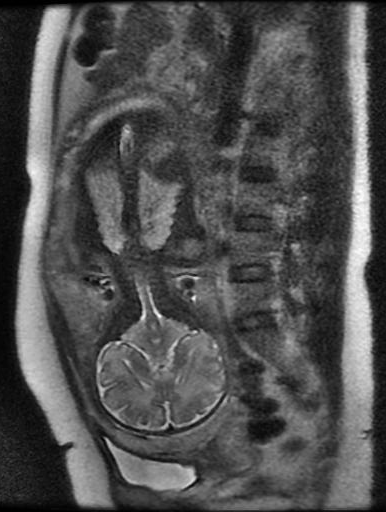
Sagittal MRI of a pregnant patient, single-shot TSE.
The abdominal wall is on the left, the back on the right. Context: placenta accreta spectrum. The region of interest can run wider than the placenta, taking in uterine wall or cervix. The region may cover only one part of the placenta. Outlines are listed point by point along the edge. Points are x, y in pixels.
Position of the placental region of interest: outline 65,146 73,162 73,180 66,203 69,241 79,274 99,299 90,363 93,385 109,423 129,435 156,442 195,431 231,407 252,467 219,470 195,461 144,455 105,433 92,413 67,331 47,283 48,248.
- The region spans about 65% of the picture's height.
- It is at most about 15% as thick as it is long.